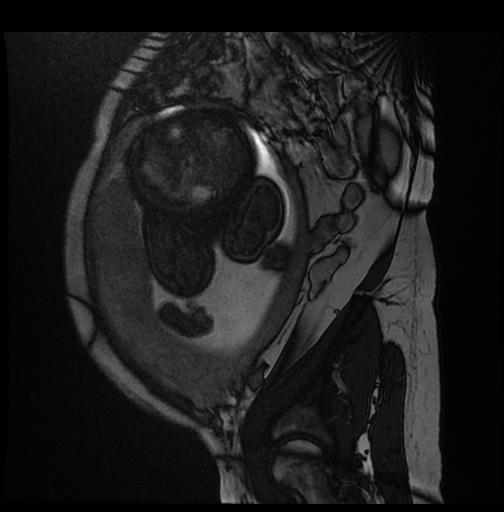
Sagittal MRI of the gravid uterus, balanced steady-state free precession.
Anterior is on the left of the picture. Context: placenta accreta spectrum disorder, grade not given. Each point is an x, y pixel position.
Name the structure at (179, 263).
Fetal limb.
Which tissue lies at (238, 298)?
Amniotic fluid.
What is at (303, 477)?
Femoral head.
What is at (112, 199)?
Placenta.